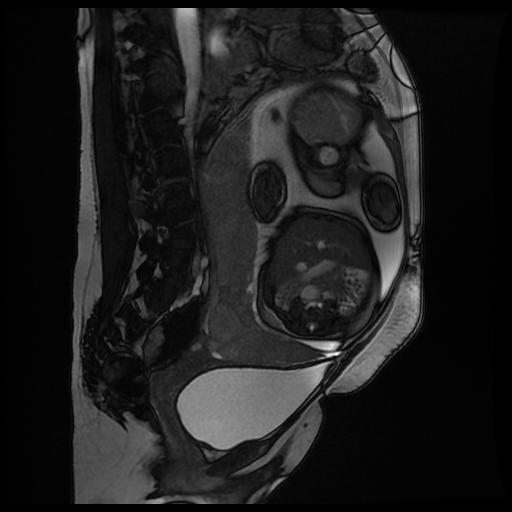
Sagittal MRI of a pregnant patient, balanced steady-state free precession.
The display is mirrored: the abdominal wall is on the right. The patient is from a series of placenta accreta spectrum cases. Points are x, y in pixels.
{"maternal vertebral body": "(152, 36) and (157, 136)", "maternal bowel": "(303, 63)", "cervix": "(189, 363)", "maternal bladder": "(222, 410)"}